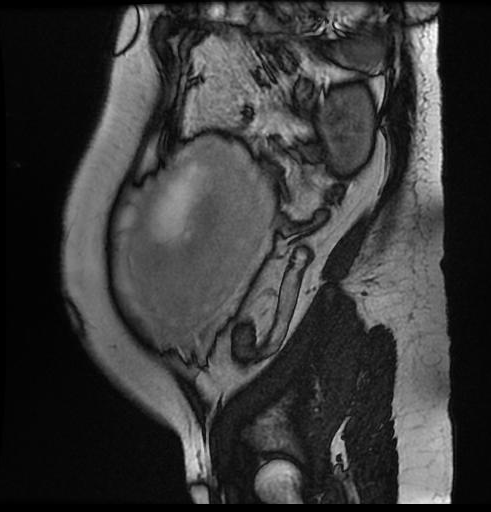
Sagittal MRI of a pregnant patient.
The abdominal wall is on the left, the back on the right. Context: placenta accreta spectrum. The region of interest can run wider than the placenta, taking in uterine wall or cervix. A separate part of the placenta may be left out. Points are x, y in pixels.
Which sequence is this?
BTFE (balanced gradient echo).
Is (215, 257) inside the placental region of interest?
Yes, it lies within the region.
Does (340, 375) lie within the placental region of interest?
No, it is outside.
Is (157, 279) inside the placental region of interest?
Yes, it lies within the region.